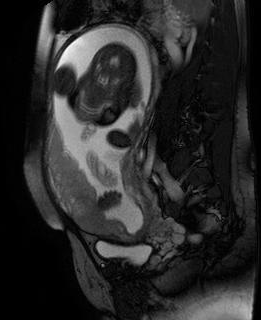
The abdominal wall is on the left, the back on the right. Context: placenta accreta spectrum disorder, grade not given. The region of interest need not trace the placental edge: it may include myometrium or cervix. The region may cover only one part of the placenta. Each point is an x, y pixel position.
Sagittal MRI of the gravid uterus, BTFE (balanced gradient echo).
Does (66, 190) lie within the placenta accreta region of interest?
Yes.
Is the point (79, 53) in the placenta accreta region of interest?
No.
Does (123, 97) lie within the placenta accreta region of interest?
No, it lies outside the region.